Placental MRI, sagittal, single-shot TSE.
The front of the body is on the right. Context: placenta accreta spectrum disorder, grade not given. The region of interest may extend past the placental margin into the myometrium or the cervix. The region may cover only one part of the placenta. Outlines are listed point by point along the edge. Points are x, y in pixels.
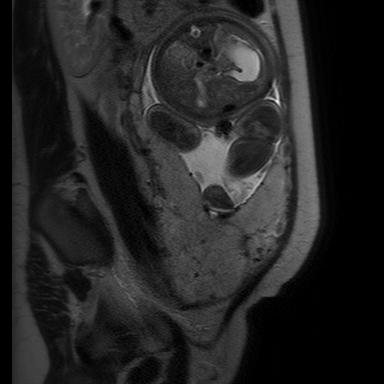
Position of the placental region of interest: outline (139, 114) (133, 118) (152, 176) (165, 263) (188, 307) (217, 300) (242, 286) (280, 242) (291, 178) (284, 141) (246, 203) (226, 218) (211, 221) (183, 164).
- The region takes up about 9% of the picture's area.